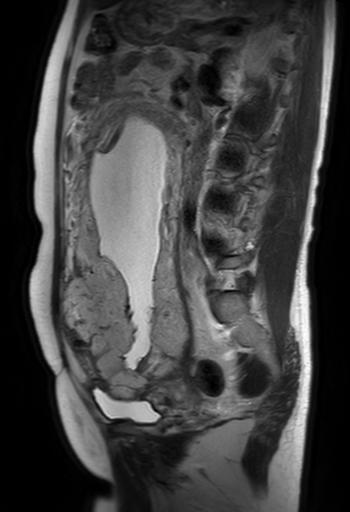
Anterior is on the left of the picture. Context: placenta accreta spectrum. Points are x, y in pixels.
Sagittal MRI of a pregnant patient, single-shot fast spin echo.
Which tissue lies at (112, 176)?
Amniotic fluid.
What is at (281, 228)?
Paraspinal muscle.
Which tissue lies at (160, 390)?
Myometrium.
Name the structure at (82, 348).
Placenta.
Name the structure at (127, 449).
Pubic bone.